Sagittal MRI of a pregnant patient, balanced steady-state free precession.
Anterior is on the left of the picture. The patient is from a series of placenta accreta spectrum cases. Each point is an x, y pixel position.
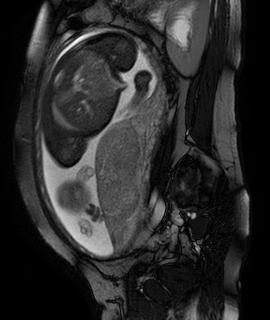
Maternal kidney: (180, 54).
Paraspinal muscle: (214, 60) and (200, 97).
Fetal trunk: (96, 90) and (63, 97).
Placenta: (119, 162).
Iliopsoas muscle: (167, 176).
Gluteal muscle: (215, 203).